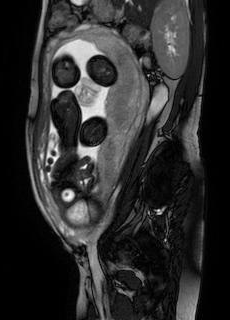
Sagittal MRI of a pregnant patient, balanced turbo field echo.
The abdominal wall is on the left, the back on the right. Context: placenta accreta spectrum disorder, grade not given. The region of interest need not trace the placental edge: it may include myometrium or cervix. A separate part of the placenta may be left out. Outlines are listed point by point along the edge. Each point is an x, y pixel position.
{"placenta accreta region of interest": "outline 93,23 116,30 126,41 146,79 148,93 142,125 107,201 97,164 108,131 105,105 120,72 109,54 79,38 81,30"}
The region is at most about 25% as thick as it is long. It spans about 55% of the picture's height.